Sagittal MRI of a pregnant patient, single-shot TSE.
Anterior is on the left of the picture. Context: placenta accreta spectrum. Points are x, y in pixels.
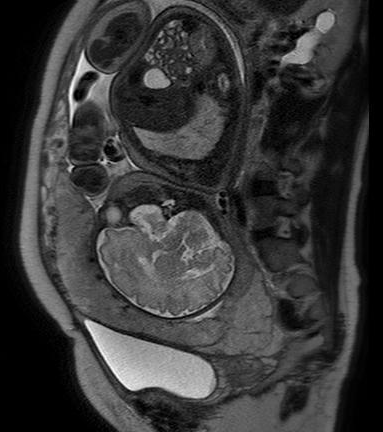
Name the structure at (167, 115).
Fetal trunk.
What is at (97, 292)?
Placenta.
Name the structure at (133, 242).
Fetal brain.
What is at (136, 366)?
Maternal bladder.